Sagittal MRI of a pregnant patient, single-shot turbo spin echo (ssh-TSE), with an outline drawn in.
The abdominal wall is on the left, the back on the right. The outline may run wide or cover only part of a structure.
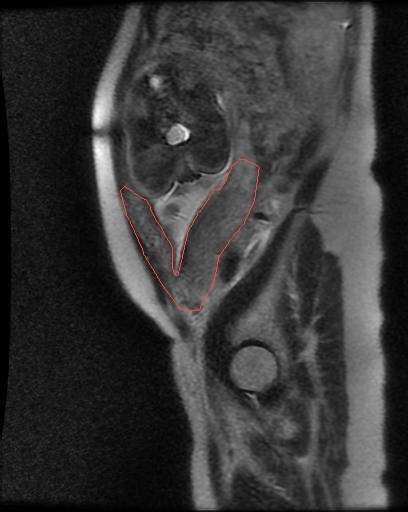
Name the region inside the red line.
The region of interest for placenta accreta. It spans about 30% of the picture's height. It takes up about 4% of the picture's area.